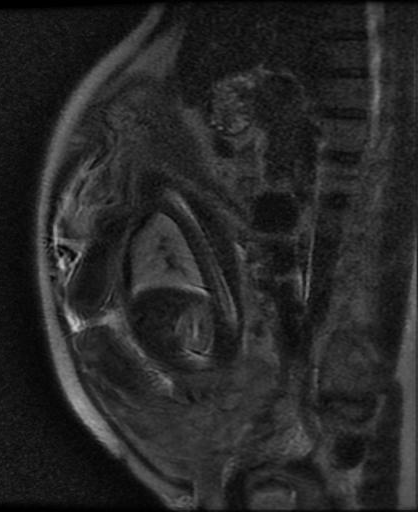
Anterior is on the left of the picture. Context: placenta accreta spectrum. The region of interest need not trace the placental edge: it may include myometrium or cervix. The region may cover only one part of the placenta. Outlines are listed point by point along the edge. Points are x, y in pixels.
MRI of the pelvis in pregnancy, sagittal plane.
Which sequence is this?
Single-shot TSE.
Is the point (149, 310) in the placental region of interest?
No, it is outside.
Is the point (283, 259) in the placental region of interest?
No.
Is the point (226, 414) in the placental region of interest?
Yes.
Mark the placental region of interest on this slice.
Placental region of interest: outline 97,329 114,331 170,398 175,378 183,374 237,369 257,355 280,365 276,399 241,460 216,473 185,477 128,440 79,368 74,339.